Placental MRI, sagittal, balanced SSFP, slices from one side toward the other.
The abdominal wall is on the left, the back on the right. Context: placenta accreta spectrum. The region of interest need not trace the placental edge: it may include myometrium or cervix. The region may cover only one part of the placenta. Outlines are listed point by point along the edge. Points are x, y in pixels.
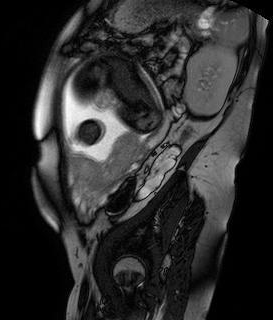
Image 1: region of interest for placenta accreta, outline 124,134 134,134 139,138 146,148 144,158 137,171 124,179 113,193 106,195 106,200 91,222 84,223 75,209 71,195 69,153 105,162 115,143.
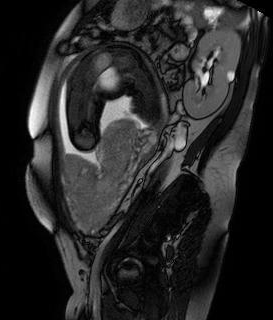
Image 2: region of interest, outline 119,120 130,120 139,130 159,126 154,153 135,172 105,223 94,233 82,232 65,202 61,151 100,169 102,137 106,128.
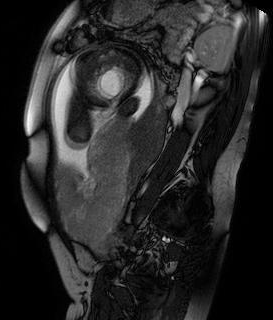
Image 3: region of interest, outline 158,98 166,121 161,148 132,191 107,245 107,254 99,258 85,244 71,238 63,225 56,198 56,164 79,172 78,188 90,198 96,185 89,171 88,151 95,134 112,120 136,121.
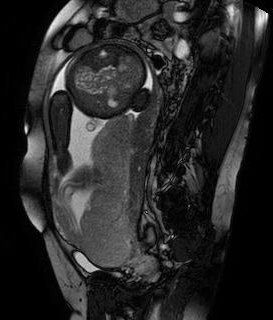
Image 4: region of interest, outline 129,114 138,120 148,116 154,119 135,234 137,245 153,266 140,274 94,264 57,231 53,218 54,204 61,209 70,231 83,235 82,216 103,177 93,157 93,139 108,120.
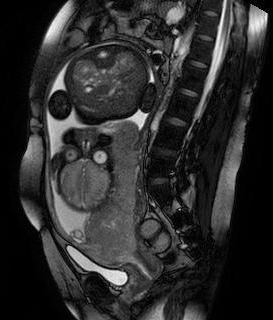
Image 5: region of interest, outline 124,124 134,124 139,130 147,128 142,159 145,213 138,232 161,264 148,290 133,281 124,264 119,267 100,263 78,244 87,241 88,220 107,206 113,192 116,158 112,147 115,133.
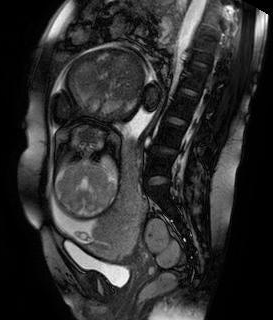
Image 6: region of interest, outline 129,137 142,140 140,188 149,210 142,239 154,264 154,272 146,277 136,277 128,266 103,260 79,244 93,242 96,223 117,203 123,148.
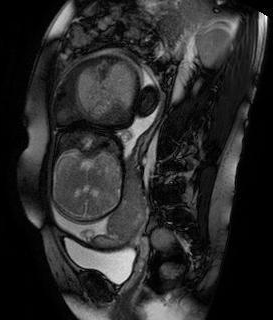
Image 7: region of interest, outline 136,152 143,152 140,169 147,219 142,234 122,247 105,249 93,246 91,240 95,236 108,234 108,225 126,190 128,158.